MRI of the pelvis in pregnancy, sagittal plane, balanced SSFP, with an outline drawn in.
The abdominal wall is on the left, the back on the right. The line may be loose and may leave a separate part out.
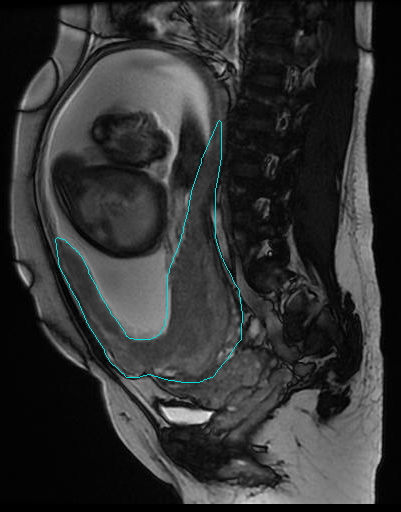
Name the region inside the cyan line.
The region of interest for placenta accreta. It takes up about 7% of the picture's area. It spans about 50% of the picture's height.